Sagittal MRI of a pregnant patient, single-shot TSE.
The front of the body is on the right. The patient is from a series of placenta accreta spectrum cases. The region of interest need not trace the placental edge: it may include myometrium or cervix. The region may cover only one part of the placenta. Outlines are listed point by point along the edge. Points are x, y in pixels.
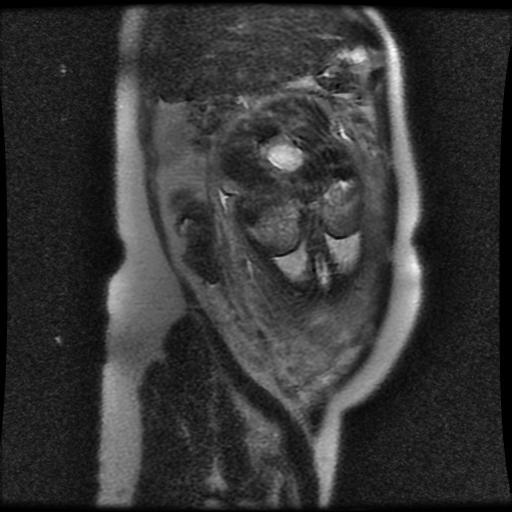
{"placental region of interest": "outline 376,165 370,178 372,246 366,270 352,297 327,315 303,318 284,312 258,292 231,247 220,244 251,342 266,362 297,378 328,372 357,341 373,311 380,241"}
The region spans about 40% of the picture's height.